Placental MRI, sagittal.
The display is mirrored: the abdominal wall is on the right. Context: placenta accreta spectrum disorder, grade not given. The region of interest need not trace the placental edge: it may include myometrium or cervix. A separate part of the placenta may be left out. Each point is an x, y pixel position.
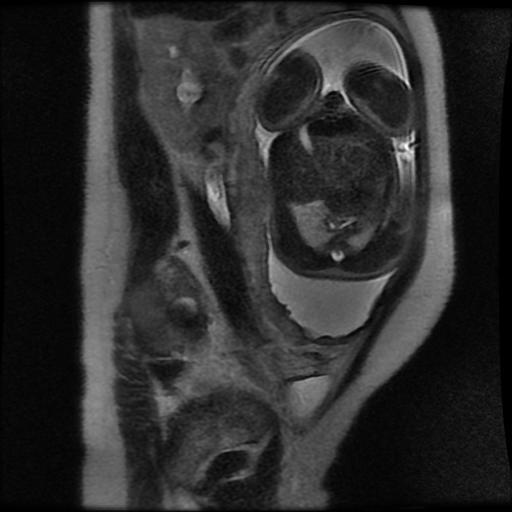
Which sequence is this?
Single-shot turbo spin echo (ssh-TSE).
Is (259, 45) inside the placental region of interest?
No.
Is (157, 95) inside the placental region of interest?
No.
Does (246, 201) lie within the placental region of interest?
Yes, it is inside.